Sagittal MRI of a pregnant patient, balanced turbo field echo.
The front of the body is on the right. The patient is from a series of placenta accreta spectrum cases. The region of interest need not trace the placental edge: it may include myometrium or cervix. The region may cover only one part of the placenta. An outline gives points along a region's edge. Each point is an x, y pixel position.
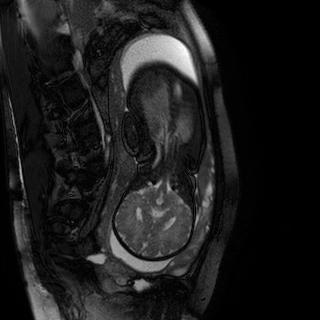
From top to bottom the placenta accreta region of interest covers roughly 70% of the picture.
Placenta accreta region of interest: outline (119, 51) (112, 62) (107, 80) (110, 129) (115, 144) (114, 171) (98, 221) (98, 241) (113, 260) (147, 280) (155, 279) (165, 272) (172, 275) (184, 273) (211, 226) (216, 191) (211, 145) (198, 171) (200, 221) (183, 254) (174, 256) (163, 270) (138, 273) (123, 264) (108, 247) (106, 235) (110, 219) (135, 164) (122, 147) (119, 133) (124, 97).